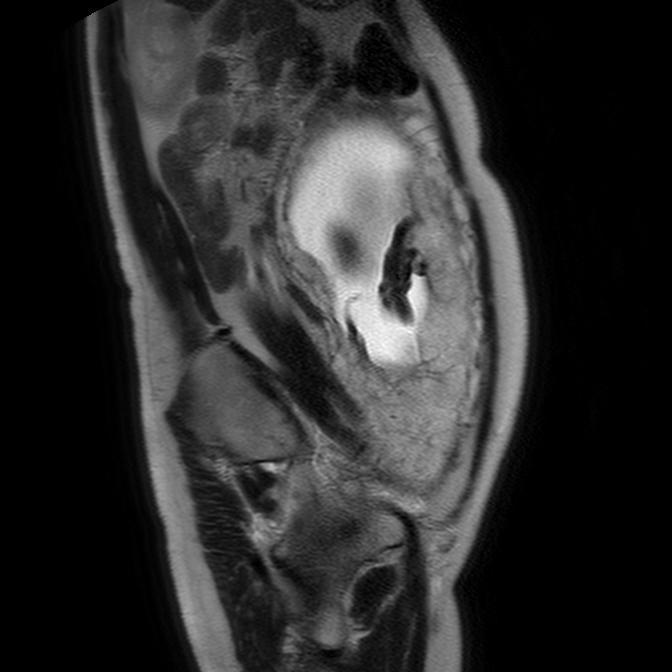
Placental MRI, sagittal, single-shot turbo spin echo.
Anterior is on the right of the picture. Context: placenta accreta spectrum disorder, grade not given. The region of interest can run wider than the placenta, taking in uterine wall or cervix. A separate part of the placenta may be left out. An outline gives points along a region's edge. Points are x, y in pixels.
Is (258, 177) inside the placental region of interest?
No.
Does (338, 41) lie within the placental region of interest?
No.
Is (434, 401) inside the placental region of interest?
Yes, it lies within the region.
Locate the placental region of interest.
Placental region of interest: outline 432,175 421,194 418,230 435,294 423,358 401,380 361,359 345,332 328,319 329,345 369,439 375,471 392,485 418,490 430,489 445,474 465,434 482,370 480,263 468,200.